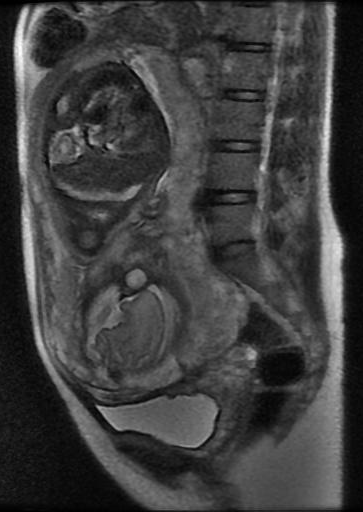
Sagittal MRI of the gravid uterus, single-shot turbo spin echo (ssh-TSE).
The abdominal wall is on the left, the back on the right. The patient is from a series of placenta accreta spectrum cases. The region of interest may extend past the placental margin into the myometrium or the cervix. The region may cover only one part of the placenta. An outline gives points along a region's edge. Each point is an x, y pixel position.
The placenta accreta region of interest is at most about 15% as thick as it is long.
Position of the placenta accreta region of interest: outline (144, 49) (174, 59) (200, 114) (195, 207) (211, 259) (240, 288) (246, 303) (242, 323) (225, 354) (188, 375) (179, 362) (180, 348) (193, 333) (197, 306) (189, 281) (162, 233) (164, 189) (175, 157) (176, 131).